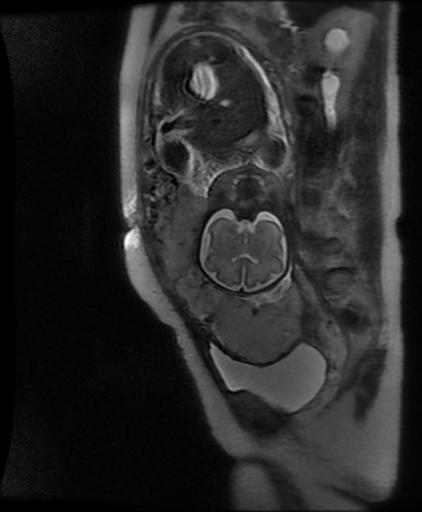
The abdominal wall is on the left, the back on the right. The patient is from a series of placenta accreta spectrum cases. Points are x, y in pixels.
Sagittal MRI of the gravid uterus, single-shot turbo spin echo (ssh-TSE).
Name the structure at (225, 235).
Fetal brain.
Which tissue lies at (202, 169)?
Amniotic fluid.
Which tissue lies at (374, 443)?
Subcutaneous fat.
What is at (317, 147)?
Maternal vertebral body.
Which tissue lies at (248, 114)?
Fetal trunk.